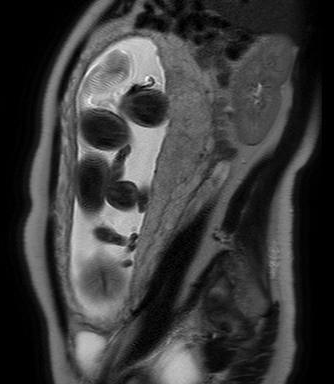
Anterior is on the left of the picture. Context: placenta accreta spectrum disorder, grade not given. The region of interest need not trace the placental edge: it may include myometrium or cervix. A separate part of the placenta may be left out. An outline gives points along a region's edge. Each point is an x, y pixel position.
Placental MRI, sagittal, single-shot turbo spin echo.
- The placenta accreta region of interest is at most about 20% as thick as it is long.
Placenta accreta region of interest: outline 164,35 175,35 210,83 214,163 173,228 138,306 128,308 153,174 171,126 165,66 152,37.